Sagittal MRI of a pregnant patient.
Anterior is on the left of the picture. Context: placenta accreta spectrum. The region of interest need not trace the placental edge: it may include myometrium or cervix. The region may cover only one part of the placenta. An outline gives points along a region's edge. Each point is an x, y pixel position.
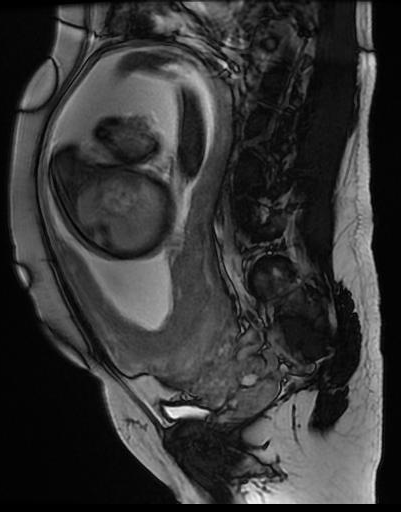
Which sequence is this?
Balanced steady-state free precession.
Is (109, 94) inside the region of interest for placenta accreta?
No.
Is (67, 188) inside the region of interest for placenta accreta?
No, it is outside.
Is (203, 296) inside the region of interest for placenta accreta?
Yes.
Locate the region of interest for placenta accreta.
Region of interest for placenta accreta: outline (214, 140) (208, 215) (239, 313) (238, 341) (249, 351) (230, 371) (197, 383) (166, 384) (150, 373) (128, 375) (118, 370) (66, 285) (56, 240) (73, 251) (100, 295) (129, 327) (158, 332) (171, 313) (174, 275) (184, 254) (194, 189) (213, 152).